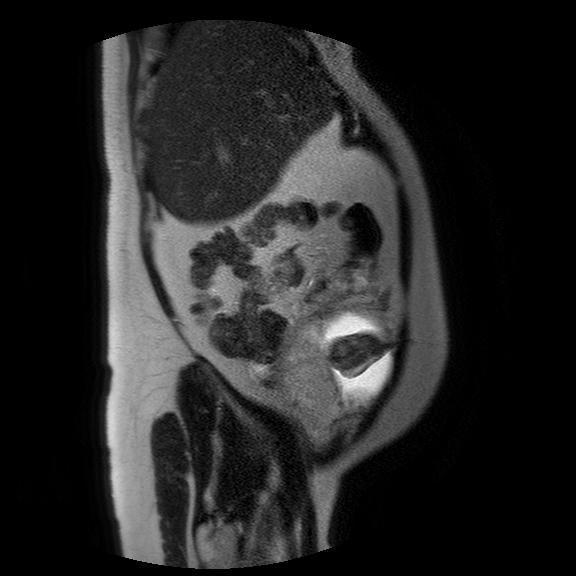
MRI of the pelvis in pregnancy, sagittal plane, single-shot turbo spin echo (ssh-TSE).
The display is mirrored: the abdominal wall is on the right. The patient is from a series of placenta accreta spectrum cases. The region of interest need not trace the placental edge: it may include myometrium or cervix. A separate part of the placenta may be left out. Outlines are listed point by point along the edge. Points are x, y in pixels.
From top to bottom the region of interest for placenta accreta covers roughly 20% of the picture. It takes up about 1% of the picture's area.
Position of the region of interest for placenta accreta: outline 313,315 297,327 281,357 300,426 323,439 339,426 342,402 321,354.